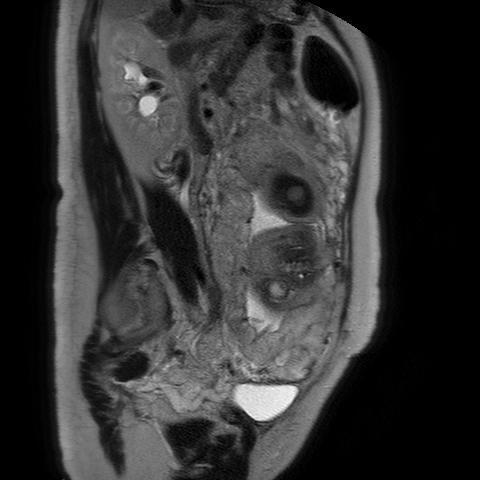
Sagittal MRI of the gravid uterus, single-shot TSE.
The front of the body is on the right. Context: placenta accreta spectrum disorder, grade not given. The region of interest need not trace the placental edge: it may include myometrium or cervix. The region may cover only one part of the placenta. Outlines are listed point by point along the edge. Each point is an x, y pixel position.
From top to bottom the placenta accreta region of interest covers roughly 55% of the picture.
Position of the placenta accreta region of interest: outline (259, 115) (246, 117) (222, 132) (201, 187) (208, 250) (219, 279) (222, 306) (215, 323) (200, 339) (199, 350) (215, 377) (277, 384) (308, 374) (325, 351) (339, 311) (342, 261) (340, 247) (324, 235) (332, 261) (318, 286) (318, 303) (285, 314) (269, 334) (257, 331) (246, 297) (244, 273) (251, 188) (273, 157) (296, 150) (283, 129).